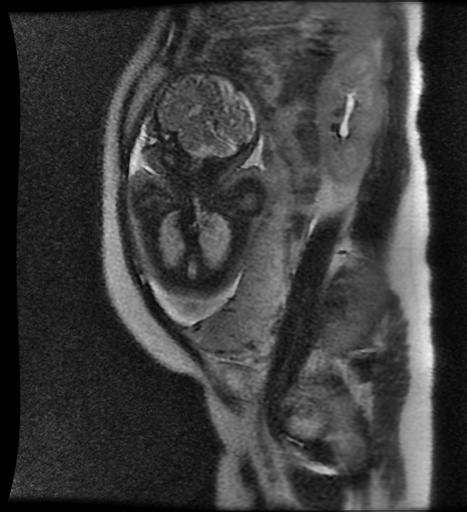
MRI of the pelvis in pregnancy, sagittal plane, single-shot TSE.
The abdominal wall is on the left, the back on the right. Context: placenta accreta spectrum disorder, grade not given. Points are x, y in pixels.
Maternal liver: (351, 29).
Maternal kidney: (369, 105).
Fetal face or neck: (204, 181).
Paraspinal muscle: (381, 187).
Iliopsoas muscle: (309, 306).
Placenta: (214, 329).